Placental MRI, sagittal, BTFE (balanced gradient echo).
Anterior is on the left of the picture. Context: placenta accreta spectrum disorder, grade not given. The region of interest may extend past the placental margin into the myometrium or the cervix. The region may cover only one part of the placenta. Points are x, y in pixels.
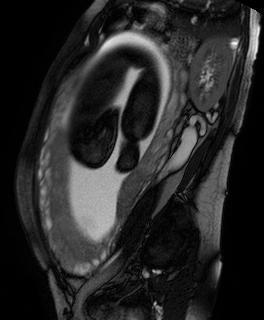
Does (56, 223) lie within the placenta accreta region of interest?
Yes.
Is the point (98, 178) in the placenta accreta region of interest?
No.